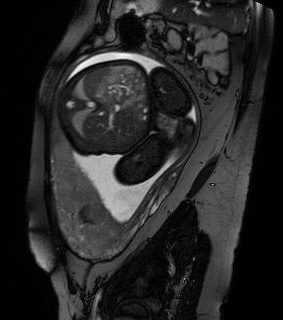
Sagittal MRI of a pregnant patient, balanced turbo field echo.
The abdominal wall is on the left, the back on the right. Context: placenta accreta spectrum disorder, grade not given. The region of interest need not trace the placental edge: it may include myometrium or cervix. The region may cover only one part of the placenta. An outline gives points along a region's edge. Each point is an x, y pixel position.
Position of the region of interest for placenta accreta: outline 51,120 70,149 74,164 114,218 126,223 147,212 123,252 106,261 85,260 76,254 60,230 51,192.
The region is at most about 35% as thick as it is long. It fills about 6% of the picture.